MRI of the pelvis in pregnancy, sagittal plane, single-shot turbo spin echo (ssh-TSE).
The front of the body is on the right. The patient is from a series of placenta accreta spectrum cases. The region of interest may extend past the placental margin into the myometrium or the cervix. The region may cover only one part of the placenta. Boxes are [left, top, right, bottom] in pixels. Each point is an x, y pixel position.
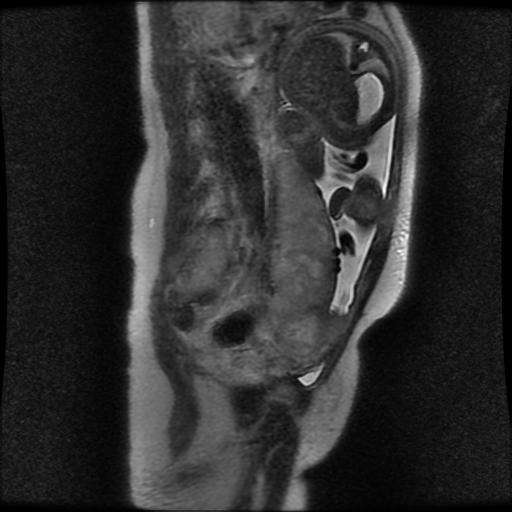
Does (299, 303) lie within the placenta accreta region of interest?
Yes, it is inside.
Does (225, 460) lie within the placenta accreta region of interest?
No, it is outside.
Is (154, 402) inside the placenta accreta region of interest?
No, it is outside.
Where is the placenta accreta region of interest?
Placenta accreta region of interest: box [252, 143, 348, 373].